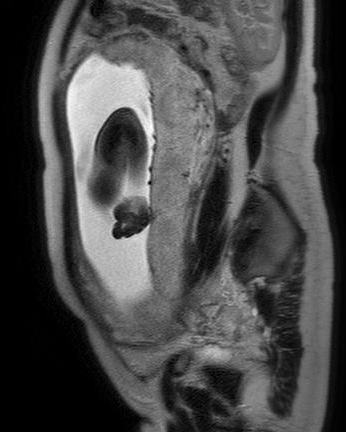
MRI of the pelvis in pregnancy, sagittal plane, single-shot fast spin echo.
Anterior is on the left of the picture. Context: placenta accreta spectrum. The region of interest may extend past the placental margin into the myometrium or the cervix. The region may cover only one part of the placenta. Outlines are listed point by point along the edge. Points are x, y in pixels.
Position of the region of interest for placenta accreta: outline (137, 28) (184, 55) (214, 101) (213, 152) (185, 246) (178, 315) (154, 284) (148, 252) (157, 135) (147, 70) (132, 60) (118, 63) (102, 54) (104, 43) (117, 33).
The region spans about 65% of the picture's height.